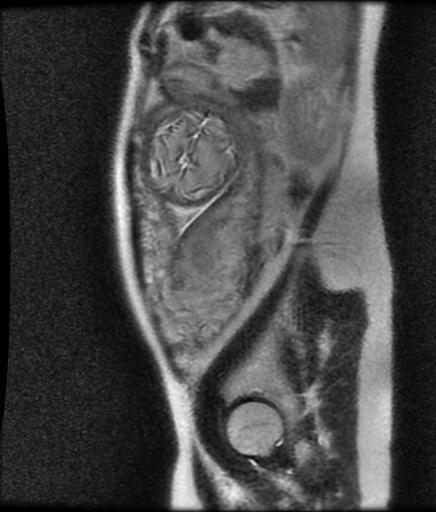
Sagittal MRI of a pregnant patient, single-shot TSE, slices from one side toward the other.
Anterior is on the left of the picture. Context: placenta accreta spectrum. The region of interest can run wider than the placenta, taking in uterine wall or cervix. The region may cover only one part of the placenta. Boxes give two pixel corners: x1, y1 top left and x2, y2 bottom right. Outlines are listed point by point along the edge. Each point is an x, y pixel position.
Image 1: placental region of interest, outline 253,166 260,180 244,293 217,331 188,347 162,334 151,297 180,236.
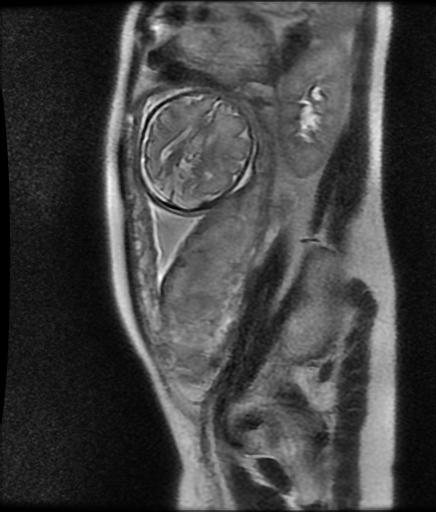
Image 2: region of interest, outline 263,179 267,213 249,286 212,373 190,378 156,349 165,324 164,285 199,222.
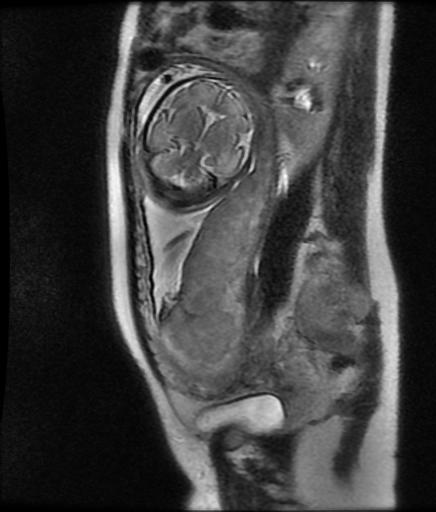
Image 3: region of interest, outline 262,162 274,168 270,212 250,273 252,358 230,395 180,390 153,357 158,327 180,300 185,260 211,211.
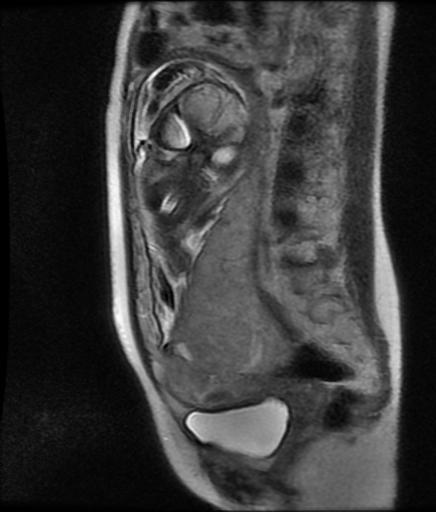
Image 4: region of interest, outline 253,173 262,177 260,286 289,335 289,359 277,384 258,401 191,407 162,380 168,346 197,260.
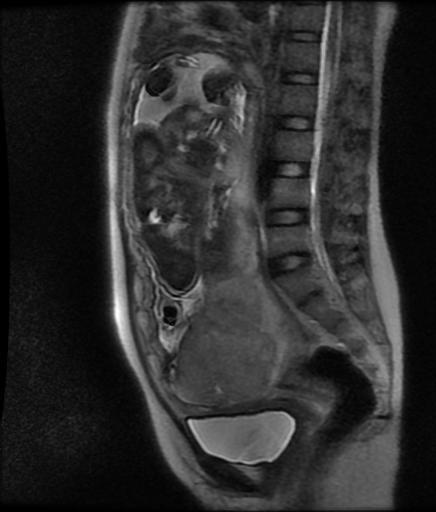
Image 5: region of interest, outline 251,206 272,289 300,324 305,348 295,373 333,391 322,418 281,404 211,411 174,393 179,351 205,299 205,277 214,285 233,274 242,219.
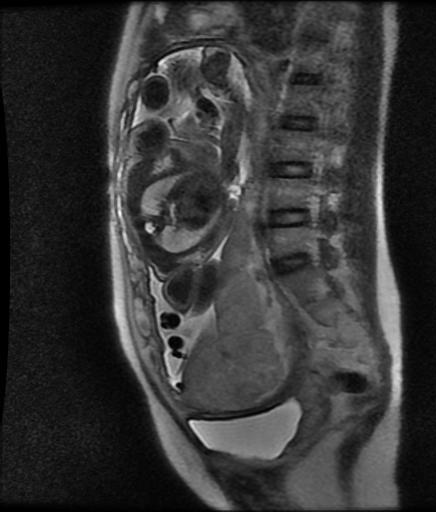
Image 6: region of interest, outline 258,197 269,282 306,330 306,366 289,391 265,406 198,412 182,405 185,370 197,346 220,337 215,311 226,247 239,212.
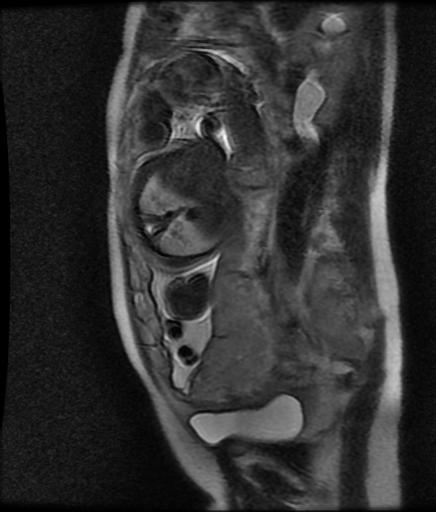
Image 7: region of interest, box x1=189 y1=204 x2=277 y2=403.
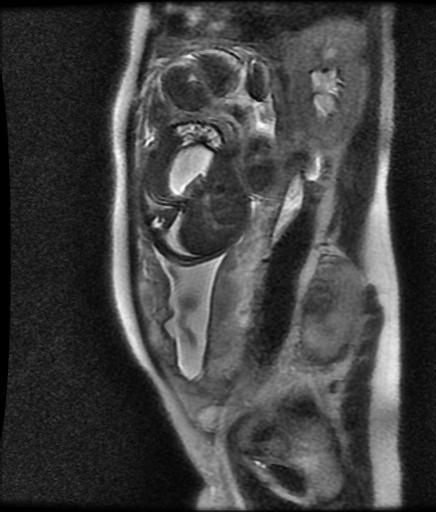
Image 8: region of interest, outline 261,195 276,213 255,337 240,378 222,394 205,391 200,384 206,375 211,306 220,268 257,216.